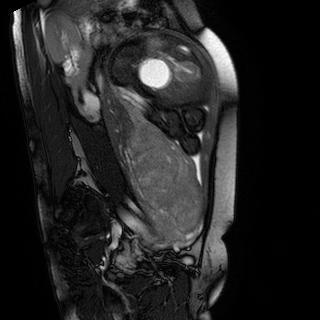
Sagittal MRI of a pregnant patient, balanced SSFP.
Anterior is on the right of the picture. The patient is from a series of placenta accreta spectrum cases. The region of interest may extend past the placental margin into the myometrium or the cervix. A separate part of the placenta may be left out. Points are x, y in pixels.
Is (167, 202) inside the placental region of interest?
Yes.
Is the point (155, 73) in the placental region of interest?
No, it is outside.
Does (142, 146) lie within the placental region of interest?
Yes.